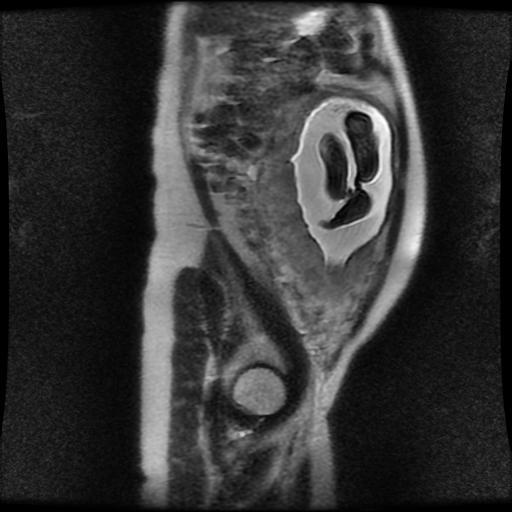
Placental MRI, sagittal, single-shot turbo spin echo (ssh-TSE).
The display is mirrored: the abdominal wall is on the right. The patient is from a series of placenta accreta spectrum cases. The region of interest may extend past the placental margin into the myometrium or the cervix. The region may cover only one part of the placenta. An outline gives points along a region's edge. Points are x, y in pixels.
The placental region of interest is at most about 25% as thick as it is long.
Position of the placental region of interest: outline 316,91 300,95 277,112 261,155 254,198 265,246 302,337 322,347 347,335 379,266 382,241 378,236 337,273 325,273 321,247 304,225 287,163 296,147 298,129 319,99.